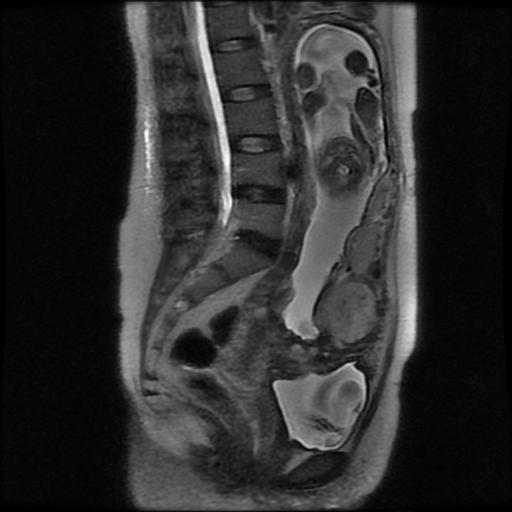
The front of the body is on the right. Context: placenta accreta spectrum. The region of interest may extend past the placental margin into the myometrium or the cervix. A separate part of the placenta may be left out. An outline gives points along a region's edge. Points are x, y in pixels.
MRI of the pelvis in pregnancy, sagittal plane, two sequences at about the same level.
Image 1, single-shot turbo spin echo (ssh-TSE): region of interest for placenta accreta, outline 389,162 364,218 347,236 341,257 318,297 314,316 322,334 307,341 283,325 283,306 293,297 290,274 315,203 312,184 304,180 298,187 282,256 248,295 224,346 219,369 229,385 245,390 259,387 275,374 304,375 331,369 345,360 356,361 379,333 385,304 384,249 395,192 395,171.
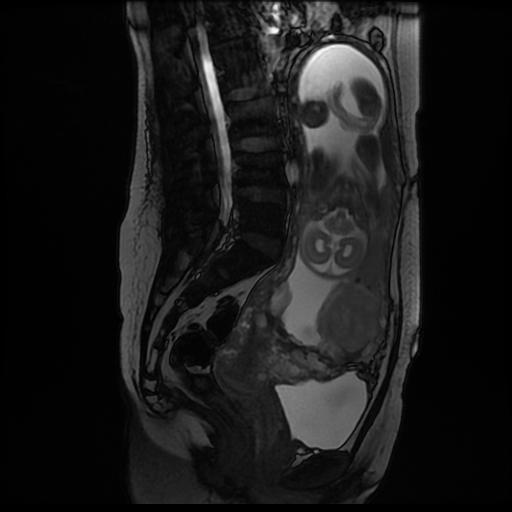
Image 2, BTFE (balanced gradient echo): region of interest, outline 388,185 377,201 361,266 327,296 319,313 319,342 307,344 292,333 287,335 281,315 288,303 286,284 304,205 304,188 293,189 282,256 245,300 216,355 224,386 241,392 275,383 331,381 347,368 356,368 371,399 385,351 391,304 389,257 401,196 400,190.